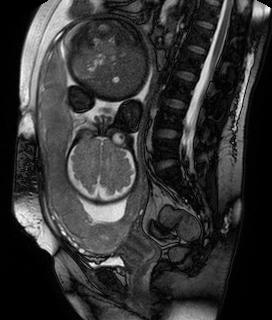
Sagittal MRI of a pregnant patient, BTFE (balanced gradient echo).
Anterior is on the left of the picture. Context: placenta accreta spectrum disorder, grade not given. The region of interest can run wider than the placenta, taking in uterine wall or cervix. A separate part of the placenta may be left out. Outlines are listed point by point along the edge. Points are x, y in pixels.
Measurements: The region of interest for placenta accreta takes up about 10% of the picture's area. It spans about 70% of the picture's height.
Region of interest for placenta accreta: outline 55,38 64,71 63,104 70,114 62,154 70,191 92,224 114,223 125,212 144,170 148,193 140,223 157,247 157,258 150,268 138,269 119,254 99,257 80,252 66,242 46,202 36,109 40,68.